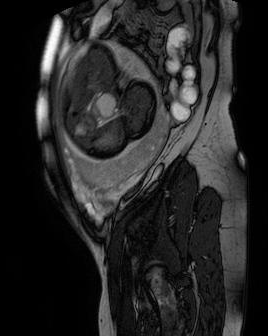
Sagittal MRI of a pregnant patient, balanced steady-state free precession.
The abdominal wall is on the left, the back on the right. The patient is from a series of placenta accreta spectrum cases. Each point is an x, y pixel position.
Subcutaneous fat: (219, 152).
Placenta: (110, 170).
Gluteal muscle: (203, 244).
Hip or thigh muscle: (124, 283).